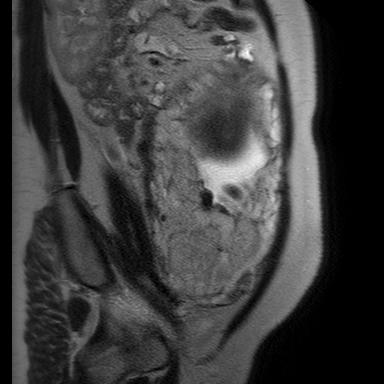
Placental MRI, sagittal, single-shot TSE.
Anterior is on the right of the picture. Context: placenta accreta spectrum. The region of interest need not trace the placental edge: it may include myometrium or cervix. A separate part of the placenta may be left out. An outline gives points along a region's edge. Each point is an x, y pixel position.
From top to bottom the region of interest for placenta accreta covers roughly 60% of the picture.
Region of interest for placenta accreta: outline 201,71 146,116 141,160 154,240 168,278 182,299 222,303 252,280 256,261 272,242 278,223 268,193 247,215 209,210 201,203 177,125 178,113 203,92.